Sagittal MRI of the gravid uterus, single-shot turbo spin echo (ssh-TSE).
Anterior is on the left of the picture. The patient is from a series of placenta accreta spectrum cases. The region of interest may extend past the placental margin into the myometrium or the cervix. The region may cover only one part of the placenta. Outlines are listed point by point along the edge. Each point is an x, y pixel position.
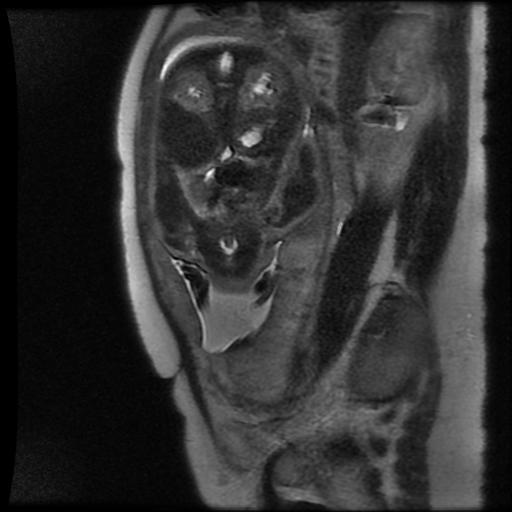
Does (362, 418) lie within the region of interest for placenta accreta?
No, it lies outside the region.
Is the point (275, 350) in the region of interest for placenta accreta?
Yes, it is inside.
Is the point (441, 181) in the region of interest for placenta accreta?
No, it lies outside the region.
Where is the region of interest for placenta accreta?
Region of interest for placenta accreta: outline 327,201 325,247 314,277 312,311 298,363 267,411 229,404 203,370 164,297 154,272 150,238 181,280 199,324 203,349 221,357 237,352 269,323 283,248.